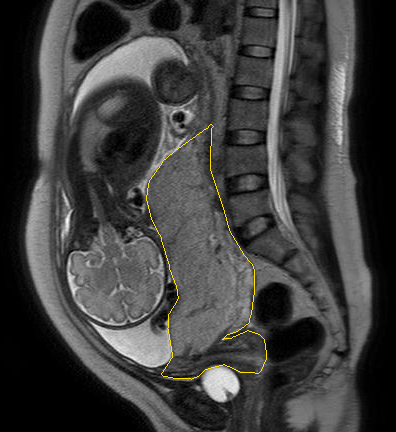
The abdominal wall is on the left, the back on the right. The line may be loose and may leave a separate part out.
Sagittal MRI of the gravid uterus, single-shot TSE, with an outline drawn in.
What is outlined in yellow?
The placenta accreta region of interest. It takes up about 9% of the picture's area. From top to bottom the region covers roughly 60% of the picture.